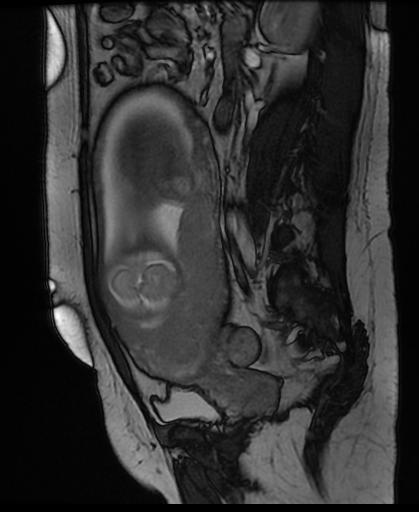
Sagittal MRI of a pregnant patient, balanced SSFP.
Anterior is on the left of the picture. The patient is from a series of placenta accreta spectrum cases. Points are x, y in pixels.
Position of the paraspinal muscle: (328, 100).
Position of the amniotic fluid: (137, 225).
Position of the fetal brain: (125, 280).
Position of the gluteal muscle: (332, 301).
Position of the placenta: (167, 341).
Position of the subcutaneous fat: (132, 435) and (353, 468).